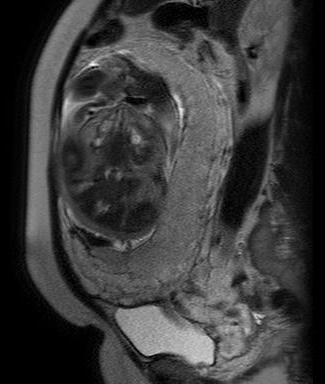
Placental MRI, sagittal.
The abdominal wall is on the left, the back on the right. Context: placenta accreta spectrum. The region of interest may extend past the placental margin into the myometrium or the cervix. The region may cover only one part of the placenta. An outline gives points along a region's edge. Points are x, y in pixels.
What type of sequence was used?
Single-shot turbo spin echo (ssh-TSE).
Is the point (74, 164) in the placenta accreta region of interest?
No, it lies outside the region.
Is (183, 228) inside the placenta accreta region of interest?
Yes, it lies within the region.
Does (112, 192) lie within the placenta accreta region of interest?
No, it is outside.
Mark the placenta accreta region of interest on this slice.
Placenta accreta region of interest: outline 121,46 170,49 206,73 221,90 233,133 201,280 162,301 130,306 85,289 71,264 62,223 64,217 87,244 123,252 151,238 164,211 186,109 173,82.